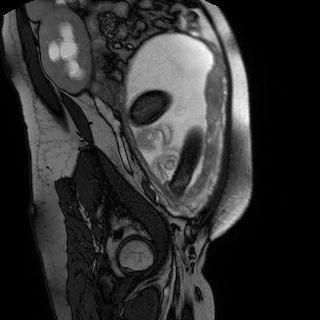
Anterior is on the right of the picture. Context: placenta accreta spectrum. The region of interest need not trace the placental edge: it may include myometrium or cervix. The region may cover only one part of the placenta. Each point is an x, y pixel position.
Sagittal MRI of a pregnant patient.
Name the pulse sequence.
Balanced SSFP.
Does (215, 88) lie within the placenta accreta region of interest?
Yes, it lies within the region.
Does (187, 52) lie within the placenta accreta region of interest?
No, it is outside.
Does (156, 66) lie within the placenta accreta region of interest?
No, it is outside.